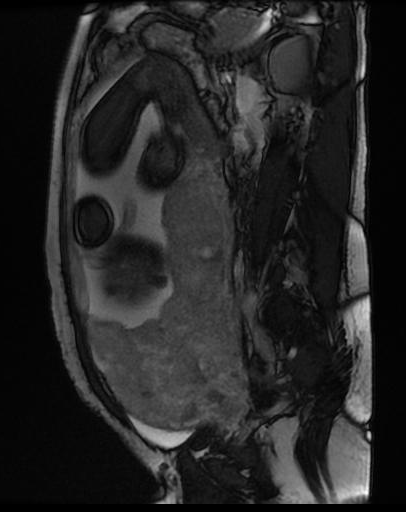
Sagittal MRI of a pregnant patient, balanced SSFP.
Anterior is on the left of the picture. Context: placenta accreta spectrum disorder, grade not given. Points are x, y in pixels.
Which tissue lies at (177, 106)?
Fetal limb.
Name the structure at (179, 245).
Placenta.
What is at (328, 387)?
Gluteal muscle.
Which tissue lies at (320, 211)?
Paraspinal muscle.
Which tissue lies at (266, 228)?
Iliopsoas muscle.